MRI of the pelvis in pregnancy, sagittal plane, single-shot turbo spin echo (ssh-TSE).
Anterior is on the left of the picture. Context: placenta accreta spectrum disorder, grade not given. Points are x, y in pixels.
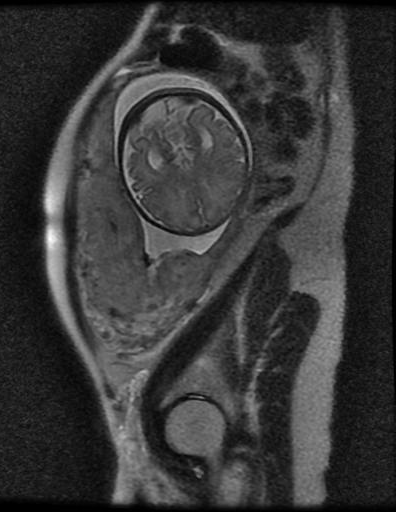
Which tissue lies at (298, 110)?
Maternal bowel.
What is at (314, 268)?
Subcutaneous fat.
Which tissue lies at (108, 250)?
Placenta.
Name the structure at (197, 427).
Femoral head.
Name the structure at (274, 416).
Gluteal muscle.